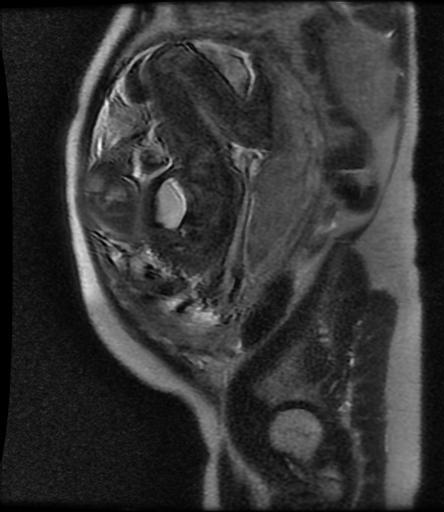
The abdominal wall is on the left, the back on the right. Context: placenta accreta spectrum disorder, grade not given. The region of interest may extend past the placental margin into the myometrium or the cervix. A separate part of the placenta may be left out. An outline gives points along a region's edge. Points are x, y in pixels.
Sagittal MRI of a pregnant patient, single-shot TSE.
Region of interest for placenta accreta: outline 273,57 298,80 318,116 322,158 320,194 296,248 264,289 254,283 247,251 258,180 286,138.
- The region spans about 45% of the picture's height.